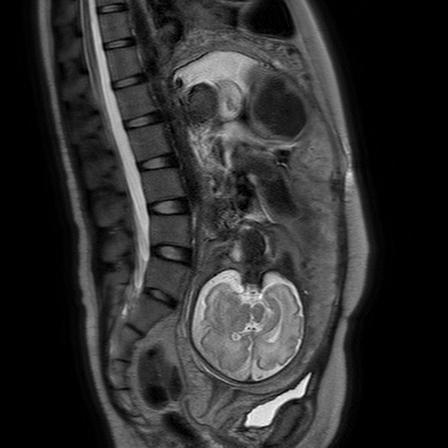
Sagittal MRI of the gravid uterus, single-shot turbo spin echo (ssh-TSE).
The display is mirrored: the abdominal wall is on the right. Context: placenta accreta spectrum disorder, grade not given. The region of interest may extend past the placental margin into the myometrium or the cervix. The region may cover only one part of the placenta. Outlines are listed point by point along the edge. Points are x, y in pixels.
Region of interest for placenta accreta: outline (313, 108) (312, 128) (293, 146) (289, 156) (293, 180) (304, 200) (299, 239) (309, 275) (309, 324) (300, 356) (270, 384) (239, 386) (201, 373) (188, 392) (187, 405) (194, 421) (205, 424) (223, 421) (234, 408) (277, 393) (297, 380) (317, 350) (335, 304) (342, 251) (340, 152) (323, 117).
Measurements: The region fills about 6% of the picture.